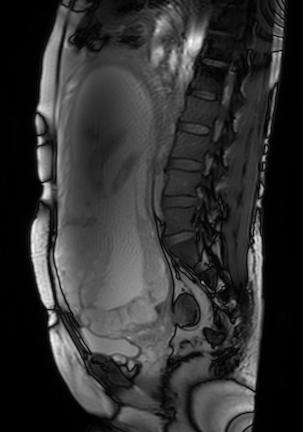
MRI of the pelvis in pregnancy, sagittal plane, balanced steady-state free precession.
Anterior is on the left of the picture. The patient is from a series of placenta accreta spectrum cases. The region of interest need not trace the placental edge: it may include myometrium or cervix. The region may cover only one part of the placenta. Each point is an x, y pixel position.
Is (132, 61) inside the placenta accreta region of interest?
No, it is outside.
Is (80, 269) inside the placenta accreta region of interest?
Yes, it is inside.